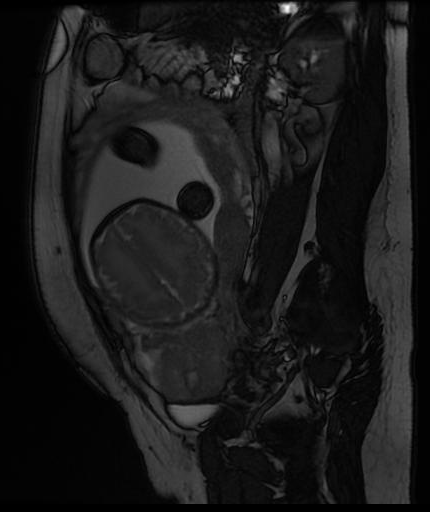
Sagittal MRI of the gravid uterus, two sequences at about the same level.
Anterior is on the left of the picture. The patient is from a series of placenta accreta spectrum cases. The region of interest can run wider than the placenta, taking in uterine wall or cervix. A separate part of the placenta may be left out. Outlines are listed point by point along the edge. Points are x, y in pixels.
Image 1, balanced turbo field echo: placental region of interest, outline (187, 99) (214, 108) (229, 122) (254, 167) (254, 224) (237, 278) (242, 351) (221, 399) (195, 404) (165, 400) (139, 367) (98, 296) (100, 293) (119, 319) (147, 330) (169, 329) (196, 319) (219, 299) (219, 252) (213, 220) (222, 203) (222, 190) (196, 148) (193, 133) (173, 120) (165, 108).
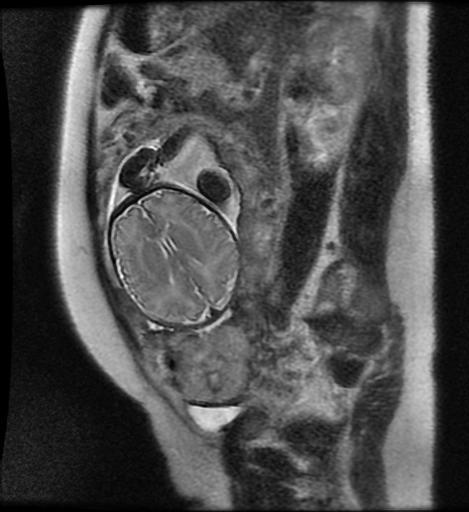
Image 2, single-shot fast spin echo: region of interest, outline (218, 115) (249, 122) (272, 146) (282, 188) (282, 228) (268, 296) (266, 345) (243, 399) (211, 401) (176, 392) (120, 296) (161, 333) (185, 330) (206, 335) (231, 314) (241, 275) (241, 190) (209, 137).